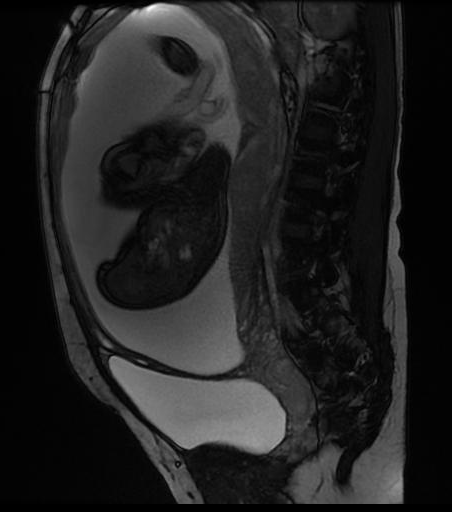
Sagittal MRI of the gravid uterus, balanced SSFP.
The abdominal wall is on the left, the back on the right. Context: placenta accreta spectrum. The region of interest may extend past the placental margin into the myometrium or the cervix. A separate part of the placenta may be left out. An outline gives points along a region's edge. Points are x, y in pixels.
Placental region of interest: outline 212,7 239,7 265,22 274,33 287,148 260,259 275,326 313,390 313,412 305,416 283,403 248,367 231,261 231,172 243,134 242,100 230,50 220,31 200,12.
- The region spans about 80% of the picture's height.
- At its thickest the region measures about 10% of its long extent.